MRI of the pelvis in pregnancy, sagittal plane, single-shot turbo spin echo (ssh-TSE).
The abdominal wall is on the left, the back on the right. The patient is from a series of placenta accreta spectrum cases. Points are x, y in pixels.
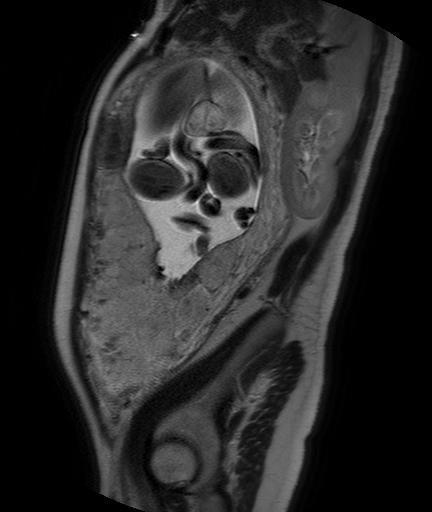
{"maternal bowel": "(310, 64)", "fetal brain": "(174, 97)", "fetal limb": "(226, 223)", "amniotic fluid": "(178, 243)", "hip bone": "(279, 308)", "placenta": "(120, 315)", "iliopsoas muscle": "(186, 387)", "hip or thigh muscle": "(140, 444)"}